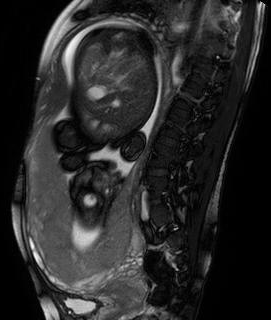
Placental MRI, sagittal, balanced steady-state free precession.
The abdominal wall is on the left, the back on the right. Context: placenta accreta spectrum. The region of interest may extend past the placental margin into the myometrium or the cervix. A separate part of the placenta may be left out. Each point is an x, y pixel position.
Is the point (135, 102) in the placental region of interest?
No, it is outside.
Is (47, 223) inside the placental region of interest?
Yes, it is inside.